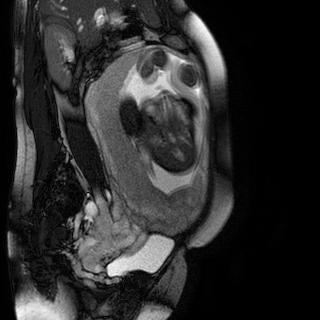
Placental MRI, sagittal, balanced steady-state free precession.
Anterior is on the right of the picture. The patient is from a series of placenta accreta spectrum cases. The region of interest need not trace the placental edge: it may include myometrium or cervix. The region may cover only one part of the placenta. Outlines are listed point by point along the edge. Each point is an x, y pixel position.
The placental region of interest fills about 10% of the picture.
{"placental region of interest": "outline (135, 51) (106, 67) (83, 95) (87, 124) (110, 194) (110, 202) (89, 237) (96, 256) (104, 259) (114, 259) (120, 252) (133, 255) (153, 232) (170, 236) (182, 232) (201, 215) (210, 190) (206, 167) (199, 167) (191, 184) (166, 199) (151, 188) (114, 110)"}